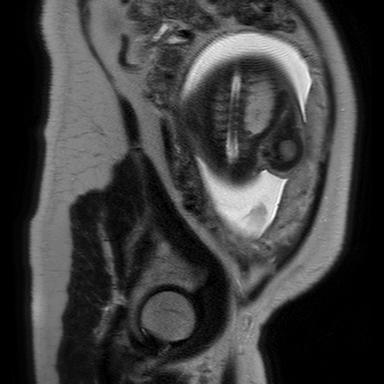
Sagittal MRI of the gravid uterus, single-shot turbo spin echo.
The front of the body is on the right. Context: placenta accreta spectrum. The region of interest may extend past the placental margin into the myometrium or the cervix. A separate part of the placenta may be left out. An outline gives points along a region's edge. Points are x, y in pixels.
The region of interest for placenta accreta spans about 45% of the picture's height. It is at most about 20% as thick as it is long.
Position of the region of interest for placenta accreta: outline (321, 75) (313, 83) (307, 103) (312, 140) (307, 159) (289, 181) (277, 213) (260, 240) (284, 244) (295, 237) (311, 209) (324, 166) (329, 118) (329, 91).